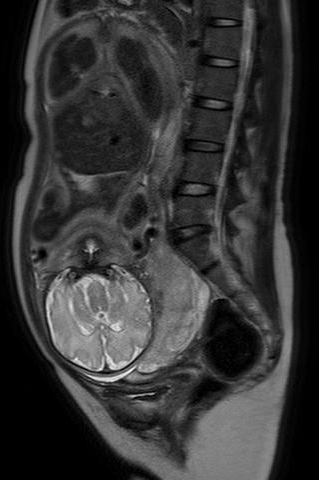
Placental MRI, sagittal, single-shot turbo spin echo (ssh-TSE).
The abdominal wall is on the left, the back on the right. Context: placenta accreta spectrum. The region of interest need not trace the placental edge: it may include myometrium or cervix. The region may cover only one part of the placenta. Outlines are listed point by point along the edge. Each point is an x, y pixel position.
Position of the region of interest for placenta accreta: outline (147, 26) (172, 53) (181, 81) (182, 126) (161, 191) (163, 226) (170, 247) (209, 289) (201, 331) (192, 349) (203, 371) (183, 381) (128, 384) (124, 381) (151, 351) (157, 335) (157, 309) (146, 275) (156, 231) (149, 198) (149, 167) (163, 132) (166, 93) (155, 55) (142, 30).
Measurements: The region is at most about 15% as thick as it is long. It fills about 7% of the picture.